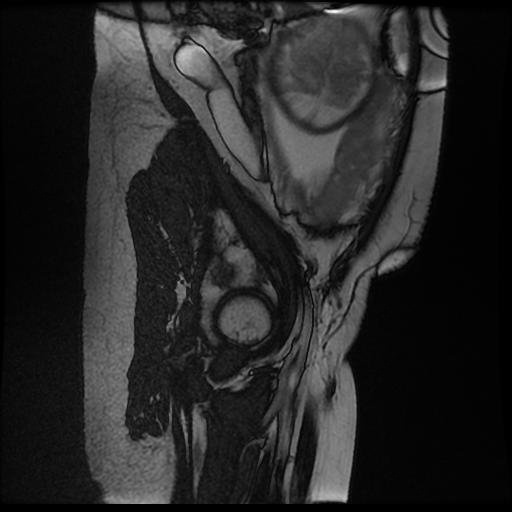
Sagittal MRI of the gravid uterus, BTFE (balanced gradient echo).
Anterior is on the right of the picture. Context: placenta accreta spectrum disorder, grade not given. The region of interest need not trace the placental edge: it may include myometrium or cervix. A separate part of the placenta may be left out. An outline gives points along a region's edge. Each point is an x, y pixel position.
Region of interest for placenta accreta: outline 385,77 350,123 319,198 309,202 317,220 352,224 381,179 405,103.
The region takes up about 3% of the picture's area. It is at most about 30% as thick as it is long.